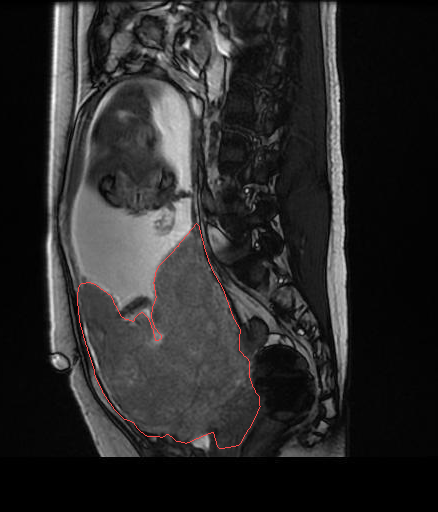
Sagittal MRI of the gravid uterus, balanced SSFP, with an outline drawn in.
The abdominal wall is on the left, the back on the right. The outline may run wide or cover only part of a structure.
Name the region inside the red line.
The placenta accreta region of interest. It is at most about 45% as thick as it is long. From top to bottom the region covers roughly 45% of the picture.